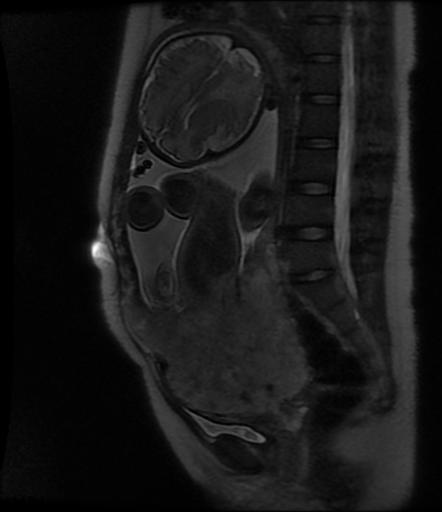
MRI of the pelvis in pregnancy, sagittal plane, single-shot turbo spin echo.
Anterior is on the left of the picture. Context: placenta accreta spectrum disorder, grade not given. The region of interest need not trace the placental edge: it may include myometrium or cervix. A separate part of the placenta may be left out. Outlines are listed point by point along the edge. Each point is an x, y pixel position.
From top to bottom the region of interest for placenta accreta covers roughly 45% of the picture.
Region of interest for placenta accreta: outline (274, 215) (292, 330) (311, 376) (303, 399) (290, 405) (301, 412) (303, 431) (285, 441) (257, 427) (206, 418) (174, 399) (119, 315) (127, 292) (154, 310) (174, 308) (216, 324) (230, 318) (253, 247).